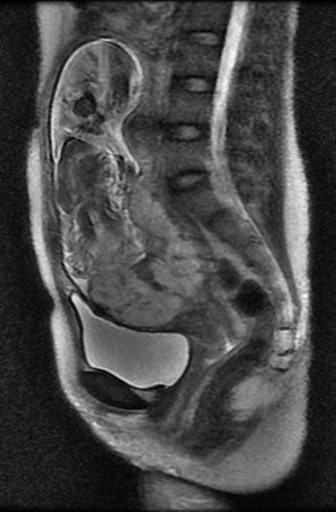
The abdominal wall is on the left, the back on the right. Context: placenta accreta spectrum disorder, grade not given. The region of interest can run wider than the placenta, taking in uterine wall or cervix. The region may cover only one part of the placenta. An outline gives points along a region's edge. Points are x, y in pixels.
Sagittal MRI of the gravid uterus, single-shot fast spin echo.
The placental region of interest spans about 35% of the picture's height.
Placental region of interest: outline 144,175 158,175 201,228 210,271 240,323 241,337 228,351 208,351 180,332 127,324 91,305 87,283 142,251 129,198 137,176.